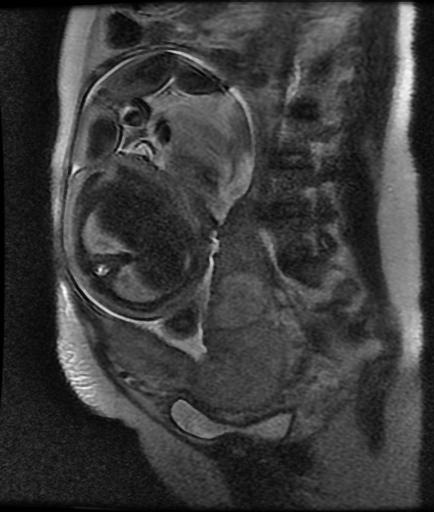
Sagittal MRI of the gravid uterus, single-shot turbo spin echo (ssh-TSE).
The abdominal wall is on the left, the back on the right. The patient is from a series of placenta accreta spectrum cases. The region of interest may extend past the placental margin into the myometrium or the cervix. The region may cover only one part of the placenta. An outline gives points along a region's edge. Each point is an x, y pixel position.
Region of interest for placenta accreta: outline (241, 200) (306, 317) (316, 349) (313, 384) (300, 407) (250, 422) (132, 384) (108, 365) (91, 313) (149, 332) (199, 361) (208, 348) (204, 318) (219, 234).
The region is at most about 45% as thick as it is long. From top to bottom the region covers roughly 45% of the picture.